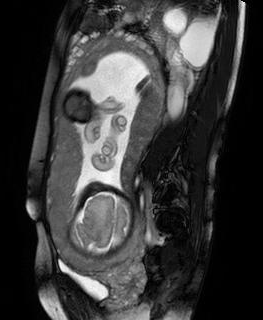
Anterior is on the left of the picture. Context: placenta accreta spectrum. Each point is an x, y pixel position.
MRI of the pelvis in pregnancy, sagittal plane, balanced SSFP.
Position of the maternal kidney: (202, 34).
Position of the paraspinal muscle: (210, 90).
Position of the umbilical cord: (118, 123) and (103, 161).
Position of the placenta: (68, 172).
Position of the fetal brain: (109, 218) and (80, 236).
Position of the rectum or sigmoid colon: (155, 291).